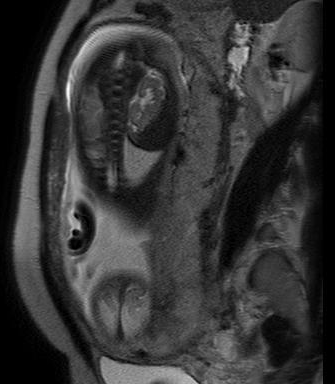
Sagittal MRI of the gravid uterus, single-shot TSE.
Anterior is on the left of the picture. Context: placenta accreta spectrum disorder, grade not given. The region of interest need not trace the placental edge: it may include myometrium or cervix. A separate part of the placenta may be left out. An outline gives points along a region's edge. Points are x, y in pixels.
Position of the placental region of interest: outline (199, 62) (214, 78) (226, 122) (226, 162) (212, 249) (221, 299) (214, 330) (229, 339) (238, 361) (231, 369) (215, 373) (128, 352) (152, 322) (150, 252) (171, 208) (171, 176) (182, 158).
- From top to bottom the region covers roughly 80% of the picture.
- At its thickest the region measures about 20% of its long extent.